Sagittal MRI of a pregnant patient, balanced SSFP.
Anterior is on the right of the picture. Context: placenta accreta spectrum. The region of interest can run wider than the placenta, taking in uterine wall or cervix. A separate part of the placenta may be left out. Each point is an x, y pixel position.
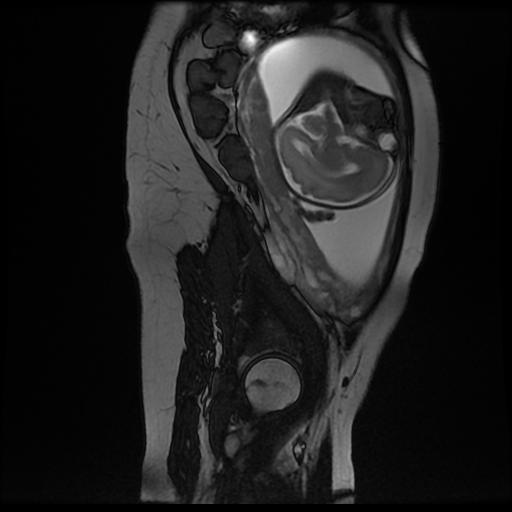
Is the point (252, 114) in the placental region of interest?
Yes, it lies within the region.
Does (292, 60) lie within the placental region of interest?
No.